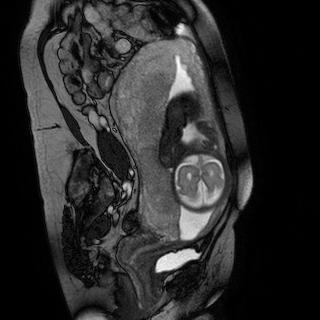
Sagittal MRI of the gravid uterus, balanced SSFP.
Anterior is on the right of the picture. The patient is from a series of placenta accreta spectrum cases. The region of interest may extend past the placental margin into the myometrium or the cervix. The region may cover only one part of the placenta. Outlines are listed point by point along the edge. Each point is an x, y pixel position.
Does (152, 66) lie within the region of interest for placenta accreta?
Yes.
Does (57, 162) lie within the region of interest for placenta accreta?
No, it is outside.
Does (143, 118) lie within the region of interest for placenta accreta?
Yes, it is inside.
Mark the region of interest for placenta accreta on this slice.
Region of interest for placenta accreta: outline 159,40 133,55 109,98 122,140 138,170 136,213 141,225 121,238 117,248 122,267 137,276 156,255 179,246 179,204 170,188 171,175 158,165 156,154 165,98 174,72 173,51.